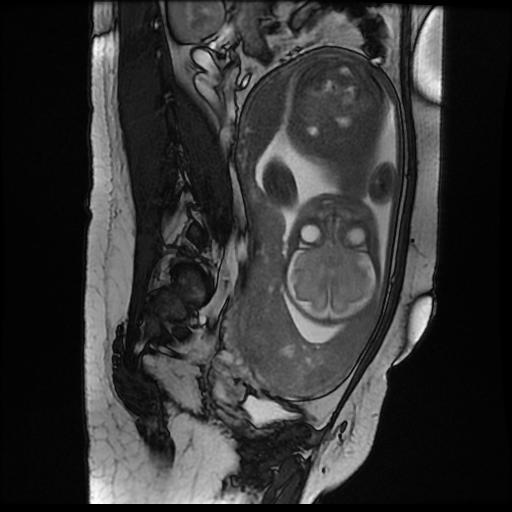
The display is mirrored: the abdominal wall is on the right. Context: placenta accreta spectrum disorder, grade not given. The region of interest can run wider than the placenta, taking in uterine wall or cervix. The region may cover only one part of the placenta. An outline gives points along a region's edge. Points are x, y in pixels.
MRI of the pelvis in pregnancy, sagittal plane, BTFE (balanced gradient echo).
Measurements: The region of interest for placenta accreta takes up about 5% of the picture's area.
Position of the region of interest for placenta accreta: outline 244,178 241,186 249,213 247,247 220,323 226,347 231,361 272,394 296,400 320,397 343,382 356,364 379,317 385,287 374,305 331,341 316,346 305,340 293,327 280,294 284,228 280,213 254,181.